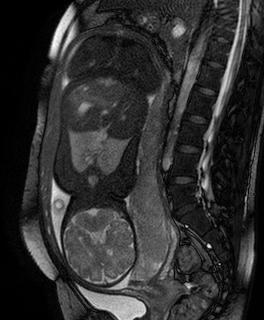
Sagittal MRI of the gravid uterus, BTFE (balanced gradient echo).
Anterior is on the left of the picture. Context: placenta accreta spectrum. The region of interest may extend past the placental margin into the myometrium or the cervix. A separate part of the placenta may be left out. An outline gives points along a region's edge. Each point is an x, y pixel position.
Region of interest for placenta accreta: outline 166,80 172,80 175,88 167,108 161,168 167,205 178,229 167,277 183,289 182,294 157,308 128,286 139,250 129,198 139,176 143,127.
The region takes up about 8% of the picture's area.